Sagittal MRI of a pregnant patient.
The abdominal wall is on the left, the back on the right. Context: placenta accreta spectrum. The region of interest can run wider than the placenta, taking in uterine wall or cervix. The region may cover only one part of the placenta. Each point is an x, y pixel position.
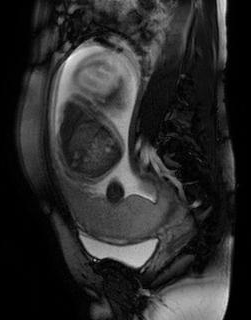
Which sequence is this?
BTFE (balanced gradient echo).
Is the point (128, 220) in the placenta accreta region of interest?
Yes, it is inside.
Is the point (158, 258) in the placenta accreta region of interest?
No, it lies outside the region.
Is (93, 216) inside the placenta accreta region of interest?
Yes.